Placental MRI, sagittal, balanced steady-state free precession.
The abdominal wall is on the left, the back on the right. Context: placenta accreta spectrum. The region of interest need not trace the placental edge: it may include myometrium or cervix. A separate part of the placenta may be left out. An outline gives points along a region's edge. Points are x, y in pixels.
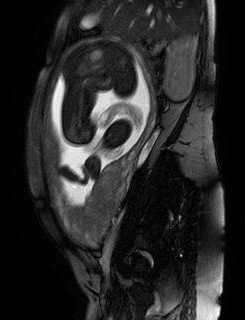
Position of the placental region of interest: outline 137,151 129,185 102,243 88,246 78,242 62,224 57,202 83,207 102,172 117,159.
The region fills about 4% of the picture. It spans about 30% of the picture's height.